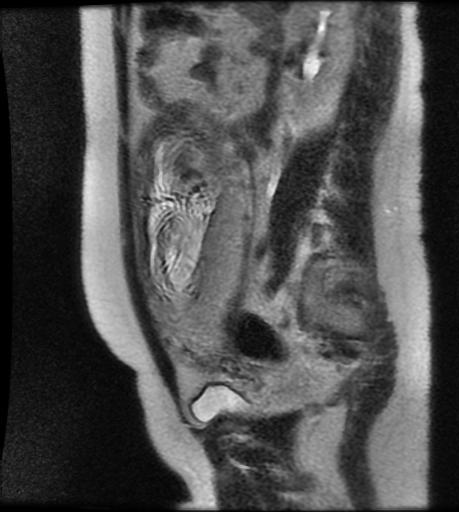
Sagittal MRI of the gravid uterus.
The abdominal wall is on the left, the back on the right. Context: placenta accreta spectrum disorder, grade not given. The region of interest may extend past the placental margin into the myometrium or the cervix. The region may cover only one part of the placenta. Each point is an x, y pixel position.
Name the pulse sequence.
Single-shot fast spin echo.
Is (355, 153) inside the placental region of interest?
No, it is outside.
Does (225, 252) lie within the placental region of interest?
Yes.